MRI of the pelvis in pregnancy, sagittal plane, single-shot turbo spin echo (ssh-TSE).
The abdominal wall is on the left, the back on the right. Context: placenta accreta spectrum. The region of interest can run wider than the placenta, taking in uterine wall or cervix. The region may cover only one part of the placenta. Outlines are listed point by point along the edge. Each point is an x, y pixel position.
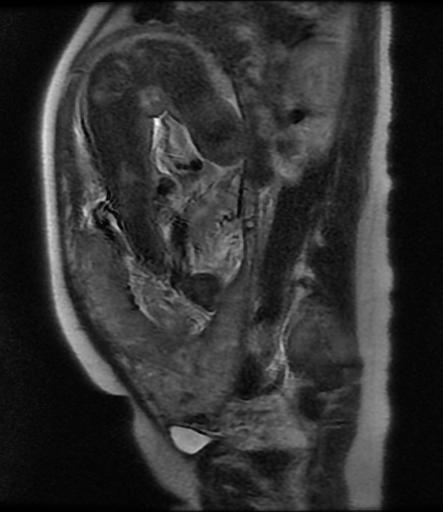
{"placenta accreta region of interest": "outline (79, 230) (112, 243) (122, 255) (139, 316) (177, 335) (205, 333) (248, 258) (240, 373) (214, 423) (171, 422) (146, 405) (73, 290) (63, 246) (67, 234)"}
The region fills about 7% of the picture.